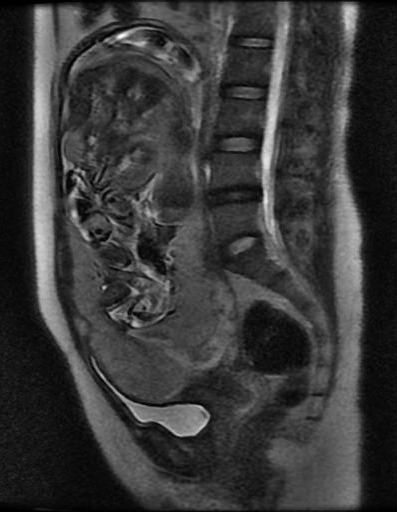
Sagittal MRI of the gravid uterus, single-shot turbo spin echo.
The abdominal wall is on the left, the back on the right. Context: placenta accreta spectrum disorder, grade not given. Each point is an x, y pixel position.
Position of the placenta: (188, 318).
Position of the rectum or sigmoid colon: (276, 343) and (294, 392).
Position of the cervix: (219, 389).
Position of the maternal bladder: (188, 423).
Position of the pubic bone: (139, 471).